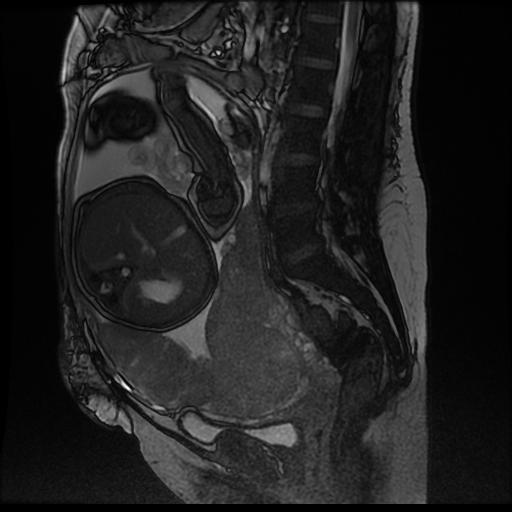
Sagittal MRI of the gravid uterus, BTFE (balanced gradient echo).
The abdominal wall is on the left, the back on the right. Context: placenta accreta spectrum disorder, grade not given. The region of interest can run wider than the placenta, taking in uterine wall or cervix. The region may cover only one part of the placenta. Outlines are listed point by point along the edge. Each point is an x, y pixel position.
The placenta accreta region of interest is at most about 40% as thick as it is long. It spans about 45% of the picture's height.
Placenta accreta region of interest: outline 253,198 275,286 340,376 335,403 309,428 209,421 190,406 156,410 105,368 84,336 85,316 153,331 180,342 192,359 210,358 206,320 221,260.